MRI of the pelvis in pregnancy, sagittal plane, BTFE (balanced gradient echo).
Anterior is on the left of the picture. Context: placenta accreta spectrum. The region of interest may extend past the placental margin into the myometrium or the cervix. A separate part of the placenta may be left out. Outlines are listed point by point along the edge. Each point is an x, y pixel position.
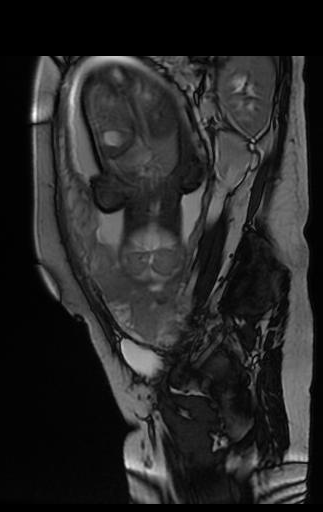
- The region of interest for placenta accreta spans about 35% of the picture's height.
- It takes up about 5% of the picture's area.
Region of interest for placenta accreta: outline (66, 167) (85, 189) (93, 209) (95, 239) (109, 250) (116, 270) (146, 290) (163, 292) (171, 288) (187, 263) (191, 243) (201, 223) (199, 251) (202, 264) (193, 304) (186, 325) (171, 349) (162, 352) (139, 347) (118, 329) (108, 314) (71, 244) (59, 181).